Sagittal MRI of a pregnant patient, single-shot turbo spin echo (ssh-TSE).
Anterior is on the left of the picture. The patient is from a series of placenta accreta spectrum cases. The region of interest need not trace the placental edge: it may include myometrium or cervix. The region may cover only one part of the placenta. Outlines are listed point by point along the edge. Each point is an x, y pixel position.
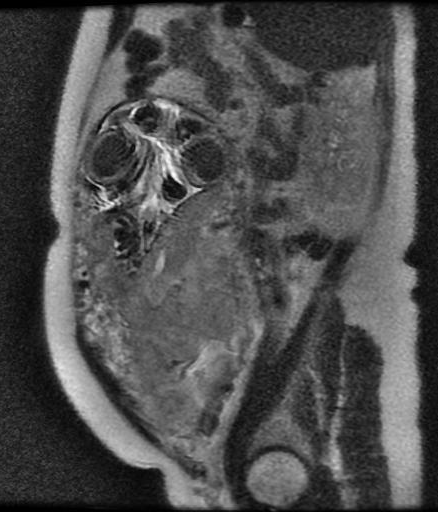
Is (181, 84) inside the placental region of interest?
No, it is outside.
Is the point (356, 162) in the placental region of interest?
No.
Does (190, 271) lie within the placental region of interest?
Yes, it lies within the region.
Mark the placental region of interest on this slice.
Placental region of interest: outline 227,180 248,326 225,382 209,393 184,435 152,426 91,337 76,207 80,197 131,269 141,265 150,242 182,205.